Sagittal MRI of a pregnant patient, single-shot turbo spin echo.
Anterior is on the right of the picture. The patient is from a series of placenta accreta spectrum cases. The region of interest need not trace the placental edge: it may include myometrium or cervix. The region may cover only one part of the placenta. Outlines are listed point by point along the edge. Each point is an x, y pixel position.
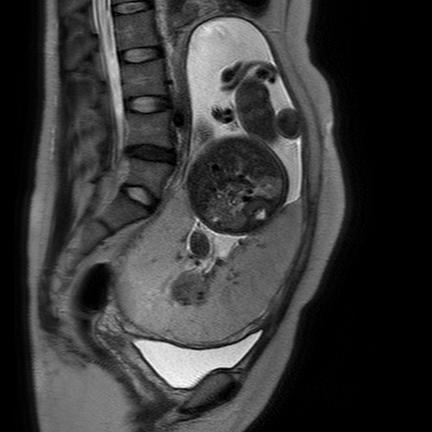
- The placental region of interest takes up about 9% of the picture's area.
Placental region of interest: outline 178,191 128,252 106,308 93,319 95,327 122,338 136,334 187,347 223,347 245,336 276,307 299,249 304,210 298,209 274,249 241,261 236,276 215,282 189,279 179,266 177,244 193,210 188,195.